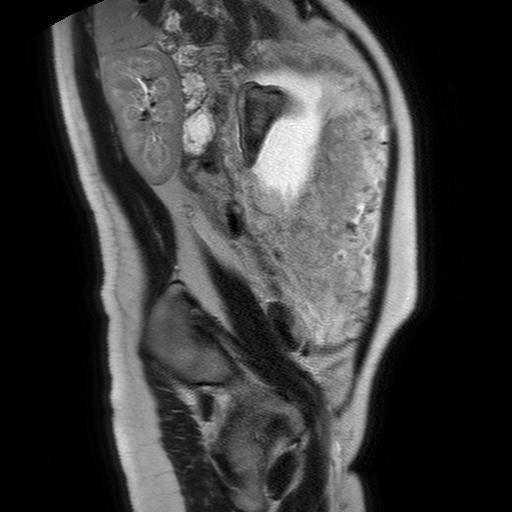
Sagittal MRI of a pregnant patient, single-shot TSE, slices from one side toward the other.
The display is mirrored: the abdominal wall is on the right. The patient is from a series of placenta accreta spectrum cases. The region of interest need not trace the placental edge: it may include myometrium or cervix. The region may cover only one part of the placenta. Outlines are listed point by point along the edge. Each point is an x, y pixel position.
Image 1: placental region of interest, outline 347,106 335,107 320,159 293,206 242,167 232,141 225,146 225,175 252,248 286,301 296,339 320,354 353,343 366,325 390,187 392,150 384,132.
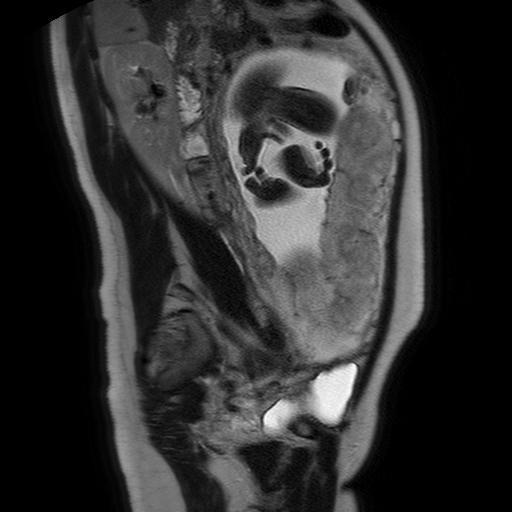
Image 2: region of interest, outline 362,84 340,135 321,277 311,289 280,271 254,233 230,175 227,184 250,282 289,333 298,366 315,369 360,354 378,328 400,129.
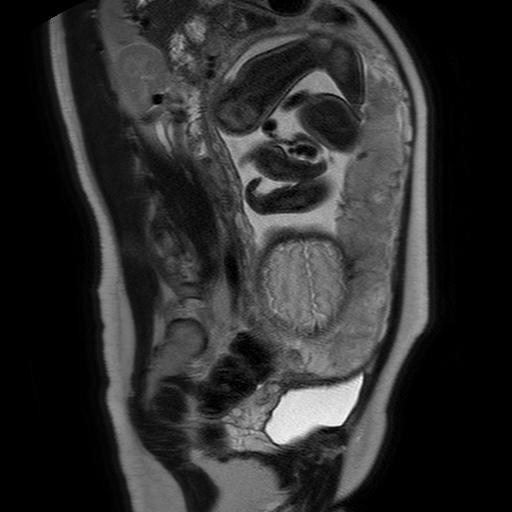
Image 3: region of interest, outline 371,62 367,123 340,221 353,272 347,309 315,340 271,335 287,376 305,381 349,376 388,328 411,156 411,102 398,70.
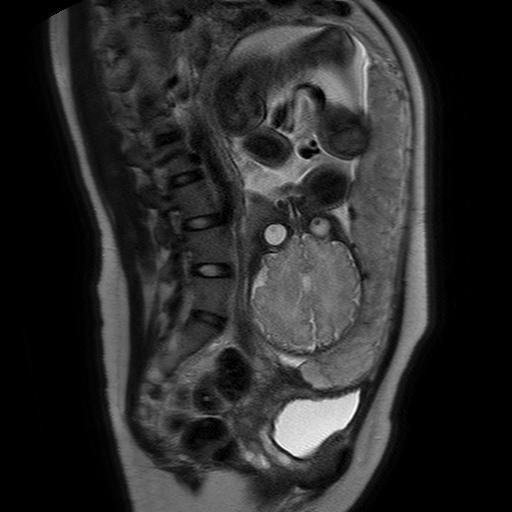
Image 4: region of interest, outline 369,53 371,135 349,209 364,281 363,307 353,329 332,352 295,368 275,363 253,329 252,388 227,412 244,435 265,426 281,400 331,395 362,381 389,334 409,183 412,123 409,94 402,79.
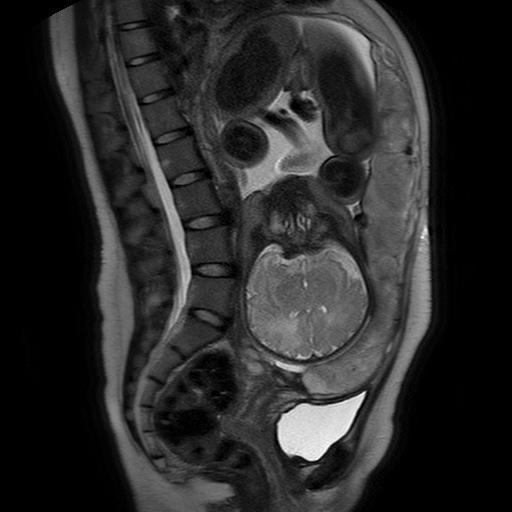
Image 5: region of interest, outline 377,38 373,40 373,55 378,138 370,164 371,180 362,198 365,214 361,225 375,294 370,322 334,361 308,367 302,375 285,375 257,362 243,369 238,402 223,415 221,423 233,435 254,438 293,398 321,399 356,391 378,372 395,340 421,178 419,122 399,62.
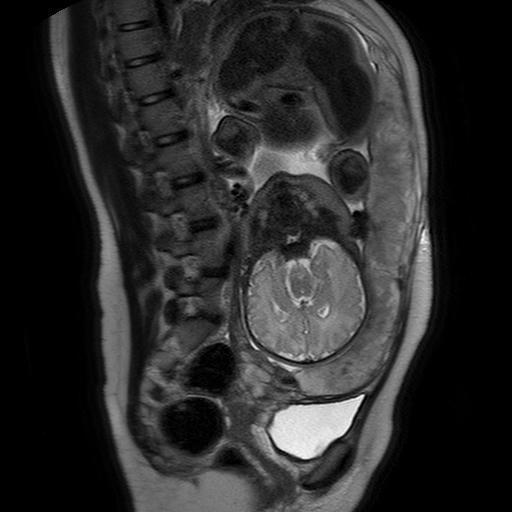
Image 6: region of interest, outline 374,44 369,54 378,63 378,103 367,193 371,228 364,246 372,295 368,326 341,357 292,373 312,402 355,393 373,380 390,357 405,308 422,201 420,162 400,76.
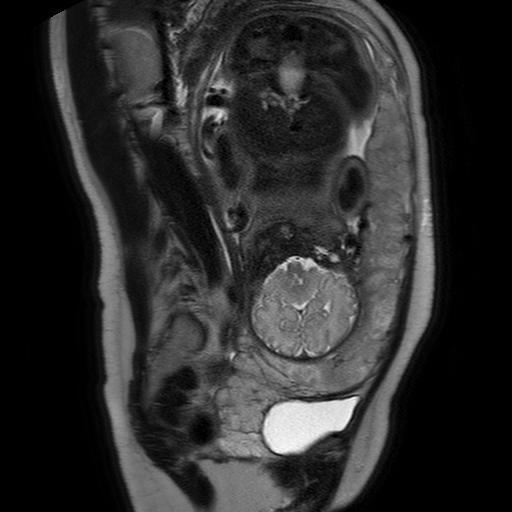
Image 7: region of interest, outline 388,87 366,145 373,188 359,272 361,321 340,352 322,361 284,360 257,348 265,373 283,392 313,397 353,387 386,354 399,320 409,268 413,151 405,103.
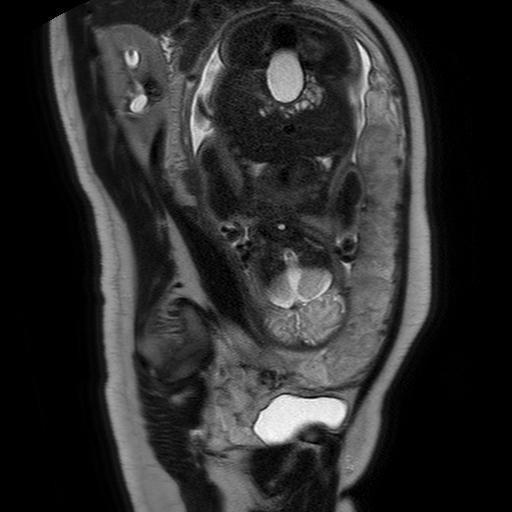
Image 8: region of interest, outline 378,67 371,71 365,103 369,119 357,156 367,197 351,289 351,319 323,352 301,355 275,348 275,361 283,377 297,388 337,389 360,384 383,349 393,323 406,140 399,94.
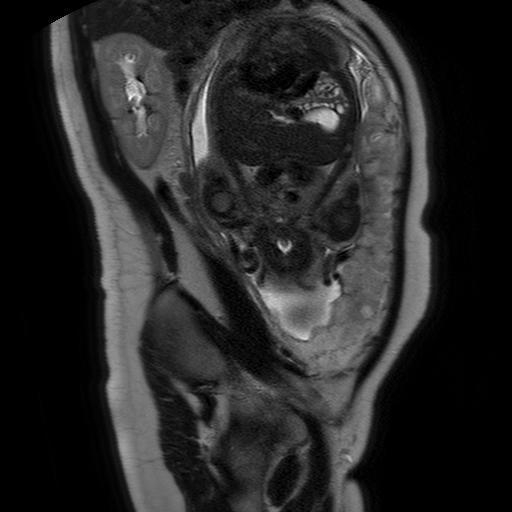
Image 9: region of interest, outline 375,73 370,84 373,108 363,120 360,140 366,191 362,234 354,256 342,268 343,291 336,300 333,319 317,329 308,342 293,339 295,354 309,374 328,376 351,366 373,345 390,291 396,192 404,155 403,119.
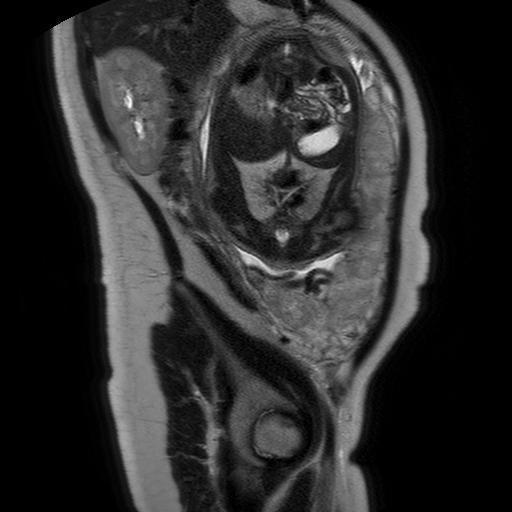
Image 10: region of interest, outline 380,110 369,120 359,164 367,220 334,272 328,298 317,300 282,287 246,267 257,300 282,339 307,362 333,362 353,352 370,328 383,286 398,146 392,119.
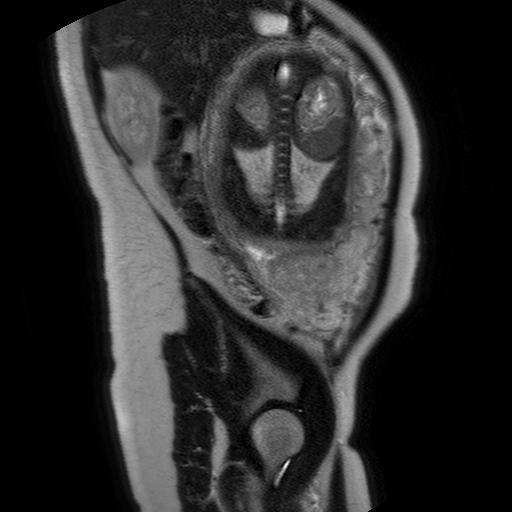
Image 11: region of interest, outline 365,125 356,155 350,232 345,243 325,255 285,254 265,261 248,257 261,291 278,316 300,330 320,335 342,330 374,276 388,212 392,140.
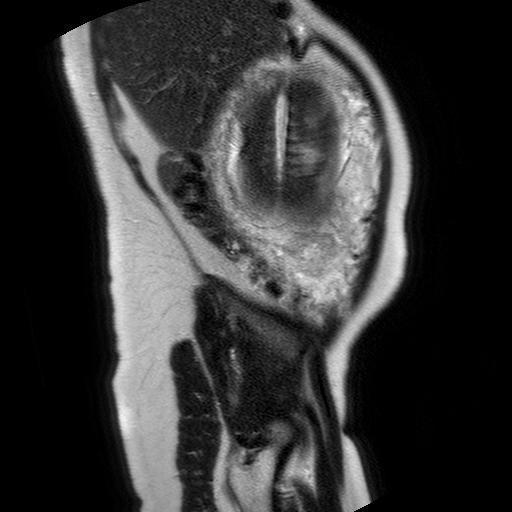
Image 12: region of interest, outline 354,83 348,86 351,156 332,218 320,233 288,237 260,232 238,217 281,281 308,301 344,296 358,269 375,210 379,145 366,100.